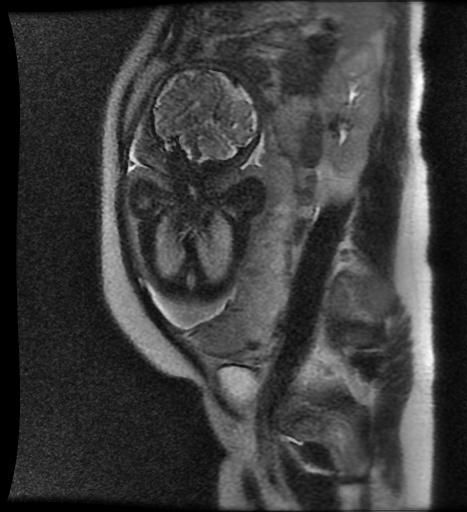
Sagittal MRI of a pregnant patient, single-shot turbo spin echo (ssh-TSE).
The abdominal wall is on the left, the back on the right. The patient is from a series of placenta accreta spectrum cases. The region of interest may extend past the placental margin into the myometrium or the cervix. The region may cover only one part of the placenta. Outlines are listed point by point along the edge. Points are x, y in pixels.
Position of the placenta accreta region of interest: outline 273,123 281,148 294,164 297,183 291,237 292,297 279,343 264,360 214,360 197,351 183,332 212,326 233,299 239,288 236,284 247,276 251,227 269,212 273,199 268,166.
At its thickest the region measures about 25% of its long extent.